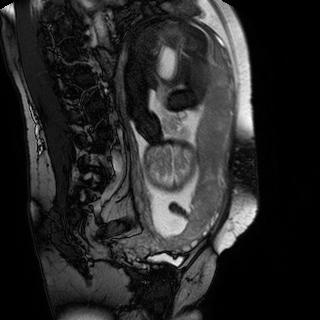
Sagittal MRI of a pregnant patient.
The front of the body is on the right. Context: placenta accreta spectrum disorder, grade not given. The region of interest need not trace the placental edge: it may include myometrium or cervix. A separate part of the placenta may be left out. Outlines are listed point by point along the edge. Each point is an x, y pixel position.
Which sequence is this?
Balanced turbo field echo.
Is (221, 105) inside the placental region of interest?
Yes, it lies within the region.
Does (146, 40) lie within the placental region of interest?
No, it is outside.
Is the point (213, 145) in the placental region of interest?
Yes, it is inside.
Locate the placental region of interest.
Placental region of interest: outline (212, 31) (215, 70) (199, 133) (201, 179) (193, 197) (191, 221) (183, 232) (164, 238) (144, 219) (145, 230) (159, 244) (173, 252) (182, 252) (196, 246) (208, 233) (221, 209) (228, 184) (233, 125) (233, 72) (224, 42).